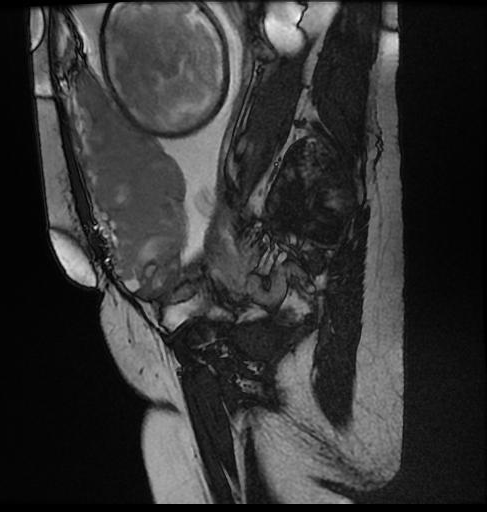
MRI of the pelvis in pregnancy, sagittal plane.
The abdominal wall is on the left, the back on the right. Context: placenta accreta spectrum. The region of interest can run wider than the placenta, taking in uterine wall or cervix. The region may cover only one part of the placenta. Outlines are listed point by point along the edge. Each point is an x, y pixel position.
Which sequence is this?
BTFE (balanced gradient echo).
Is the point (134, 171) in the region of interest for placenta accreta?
Yes.
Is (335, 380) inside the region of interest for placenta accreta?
No, it is outside.
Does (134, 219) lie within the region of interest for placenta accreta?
Yes, it is inside.
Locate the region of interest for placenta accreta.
Region of interest for placenta accreta: outline 84,63 124,121 176,163 185,262 207,250 222,184 237,242 229,289 204,280 188,298 159,306 129,290 110,266 65,108.